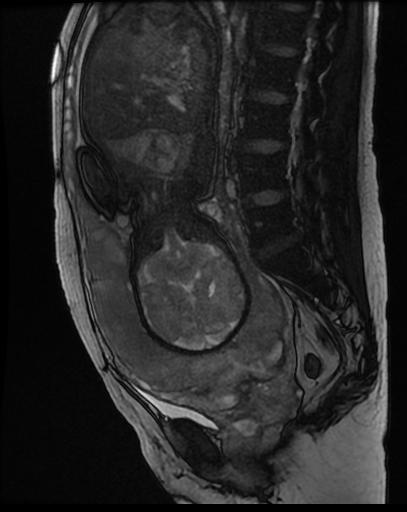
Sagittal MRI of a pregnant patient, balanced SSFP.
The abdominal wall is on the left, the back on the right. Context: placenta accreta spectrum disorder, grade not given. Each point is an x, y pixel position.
{"fetal trunk": "(116, 66) and (177, 125)", "maternal vertebral body": "(268, 172)", "fetal limb": "(91, 179)", "placenta": "(122, 311)", "fetal brain": "(201, 315)", "subcutaneous fat": "(344, 461)"}